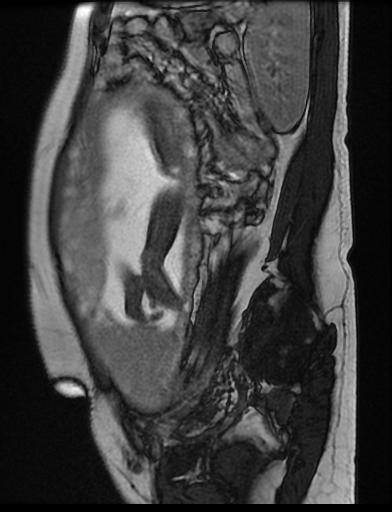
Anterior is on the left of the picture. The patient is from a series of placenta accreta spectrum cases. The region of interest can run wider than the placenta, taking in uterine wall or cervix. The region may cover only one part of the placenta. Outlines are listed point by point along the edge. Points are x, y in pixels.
Sagittal MRI of the gravid uterus, BTFE (balanced gradient echo).
From top to bottom the region of interest for placenta accreta covers roughly 20% of the picture. It fills about 3% of the picture.
Position of the region of interest for placenta accreta: outline 89,317 104,325 175,333 177,377 165,405 153,414 126,406 114,379 92,354 86,336.